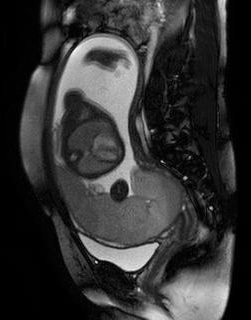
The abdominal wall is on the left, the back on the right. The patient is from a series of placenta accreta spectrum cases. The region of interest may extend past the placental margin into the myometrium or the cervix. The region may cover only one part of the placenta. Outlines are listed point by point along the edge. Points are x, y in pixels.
MRI of the pelvis in pregnancy, sagittal plane, balanced steady-state free precession.
From top to bottom the region of interest for placenta accreta covers roughly 30% of the picture.
Region of interest for placenta accreta: outline (144, 156) (172, 173) (185, 187) (197, 219) (198, 234) (193, 241) (150, 239) (115, 247) (77, 231) (55, 184) (56, 167) (70, 174) (87, 194) (104, 192) (113, 202) (121, 202) (137, 196) (131, 175) (140, 168).